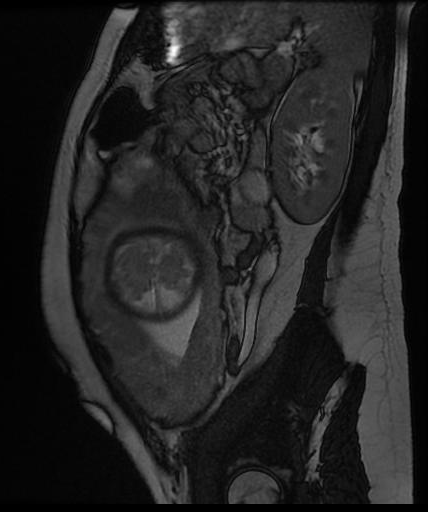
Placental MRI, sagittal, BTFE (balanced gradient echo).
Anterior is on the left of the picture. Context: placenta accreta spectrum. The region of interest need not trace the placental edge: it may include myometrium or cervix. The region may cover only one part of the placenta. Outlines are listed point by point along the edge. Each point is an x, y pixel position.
Position of the region of interest for placenta accreta: outline 217,275 225,320 221,379 203,413 184,425 165,427 146,413 117,378 113,358 89,318 88,299 101,290 150,336 169,369 179,364 200,315 206,285.
- The region fills about 5% of the picture.